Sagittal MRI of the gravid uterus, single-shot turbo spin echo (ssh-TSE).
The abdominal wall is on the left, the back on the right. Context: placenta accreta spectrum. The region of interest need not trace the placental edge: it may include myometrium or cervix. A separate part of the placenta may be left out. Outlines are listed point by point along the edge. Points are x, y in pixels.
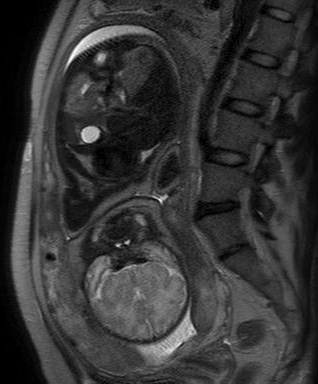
The region of interest for placenta accreta fills about 9% of the picture. From top to bottom the region covers roughly 55% of the picture.
Position of the region of interest for placenta accreta: outline 189,174 188,216 192,231 228,290 229,307 225,336 199,350 227,346 230,374 218,383 184,383 173,379 123,379 97,369 84,360 60,331 51,305 55,272 64,245 69,269 89,318 110,339 138,352 147,369 168,366 185,341 195,337 198,331 191,315 194,293 185,251 162,214.